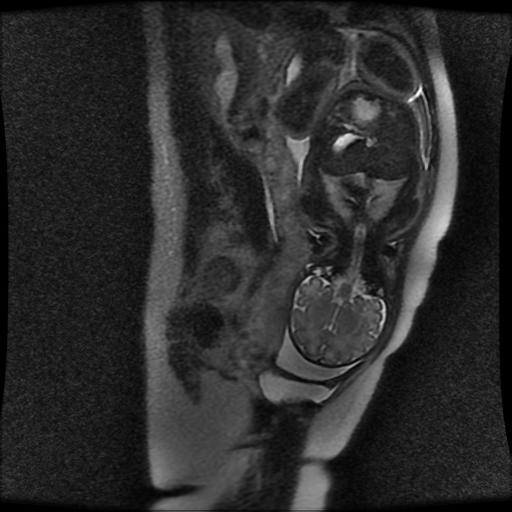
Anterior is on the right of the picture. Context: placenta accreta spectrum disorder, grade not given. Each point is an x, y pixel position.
Sagittal MRI of a pregnant patient, single-shot turbo spin echo.
Position of the paraspinal muscle: (181, 55) and (194, 127).
Position of the fetal trunk: (390, 154).
Position of the placenta: (296, 247).
Position of the fetal brain: (320, 312).
Position of the gluteal muscle: (199, 425).
Position of the hip or thigh muscle: (280, 460).